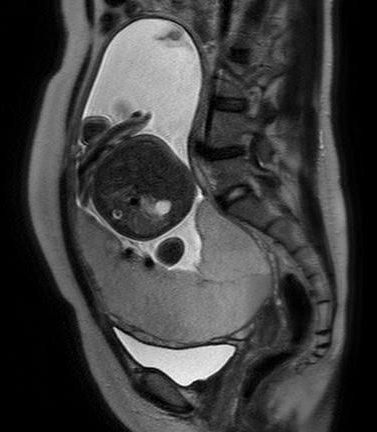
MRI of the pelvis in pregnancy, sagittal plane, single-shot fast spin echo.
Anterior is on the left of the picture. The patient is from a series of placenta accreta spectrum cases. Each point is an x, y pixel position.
Amniotic fluid: (177, 66).
Maternal vertebral body: (236, 125).
Subcutaneous fat: (48, 169).
Fetal trunk: (131, 217).
Placenta: (124, 297) and (229, 299).
Maternal bladder: (199, 365).
Rectum or sigmoid colon: (265, 367).